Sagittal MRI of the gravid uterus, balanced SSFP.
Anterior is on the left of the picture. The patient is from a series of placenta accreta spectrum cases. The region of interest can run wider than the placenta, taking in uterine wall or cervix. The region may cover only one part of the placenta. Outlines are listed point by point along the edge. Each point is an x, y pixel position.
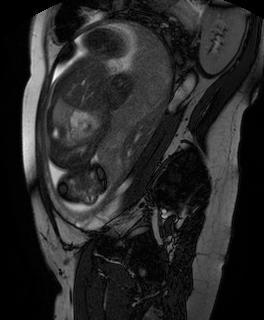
Placenta accreta region of interest: outline 133,23 155,29 163,40 171,60 172,92 132,167 109,190 98,150 114,129 114,115 134,86 138,44.
The region is at most about 25% as thick as it is long. From top to bottom the region covers roughly 50% of the picture.